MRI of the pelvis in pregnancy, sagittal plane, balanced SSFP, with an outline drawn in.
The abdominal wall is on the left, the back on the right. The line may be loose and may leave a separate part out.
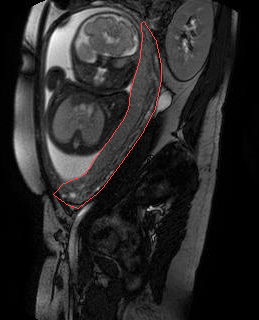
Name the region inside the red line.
The region of interest for placenta accreta. It takes up about 5% of the picture's area.